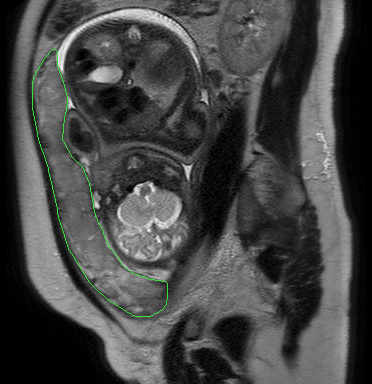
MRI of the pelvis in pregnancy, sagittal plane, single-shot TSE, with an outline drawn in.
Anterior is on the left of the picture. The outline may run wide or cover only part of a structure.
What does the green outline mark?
The region of interest for placenta accreta. From top to bottom the region covers roughly 70% of the picture.